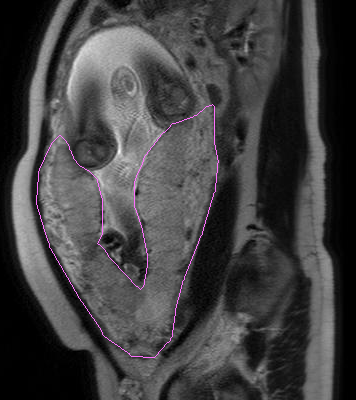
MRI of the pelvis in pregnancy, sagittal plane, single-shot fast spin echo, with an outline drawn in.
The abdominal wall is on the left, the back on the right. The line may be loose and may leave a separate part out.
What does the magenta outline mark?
The placenta accreta region of interest. It takes up about 15% of the picture's area.